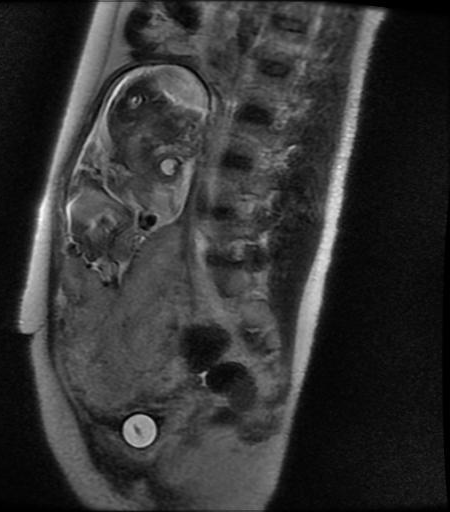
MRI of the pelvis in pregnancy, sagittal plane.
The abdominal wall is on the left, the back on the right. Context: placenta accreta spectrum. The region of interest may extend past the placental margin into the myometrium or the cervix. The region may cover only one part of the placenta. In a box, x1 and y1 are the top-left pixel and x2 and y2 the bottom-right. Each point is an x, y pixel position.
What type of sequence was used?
Single-shot TSE.
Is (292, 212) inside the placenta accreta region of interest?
No.
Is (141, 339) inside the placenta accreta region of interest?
Yes.
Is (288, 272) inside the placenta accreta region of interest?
No, it lies outside the region.
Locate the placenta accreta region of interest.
Placenta accreta region of interest: box x1=58 y1=211 x2=194 y2=417.